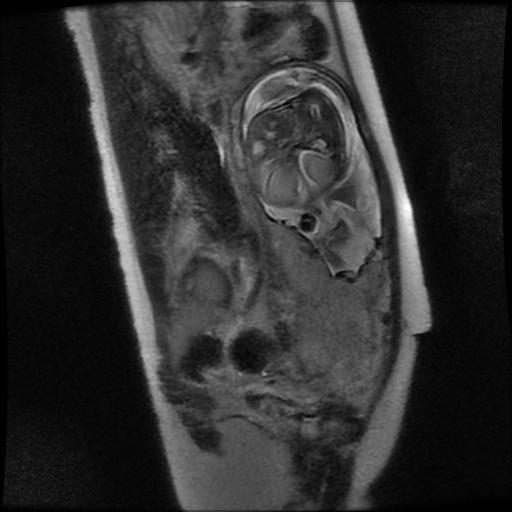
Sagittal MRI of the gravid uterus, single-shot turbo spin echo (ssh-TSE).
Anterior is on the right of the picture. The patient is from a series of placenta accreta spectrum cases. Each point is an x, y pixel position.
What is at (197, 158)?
Iliopsoas muscle.
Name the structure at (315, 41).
Maternal bowel.
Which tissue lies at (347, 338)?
Placenta.
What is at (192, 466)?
Gluteal muscle.
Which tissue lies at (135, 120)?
Paraspinal muscle.